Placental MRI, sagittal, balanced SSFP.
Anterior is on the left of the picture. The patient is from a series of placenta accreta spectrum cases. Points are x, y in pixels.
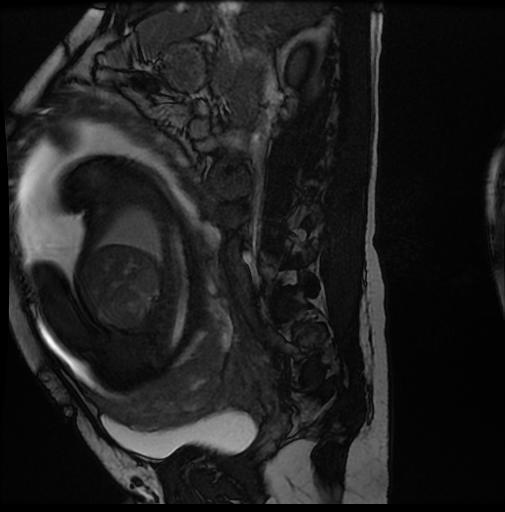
Position of the maternal bowel: (244, 108).
Position of the paraspinal muscle: (343, 207) and (343, 319).
Position of the amniotic fluid: (47, 236).
Position of the placenta: (197, 402).
Position of the maternal bladder: (232, 437).
Position of the subcutaneous fat: (360, 473).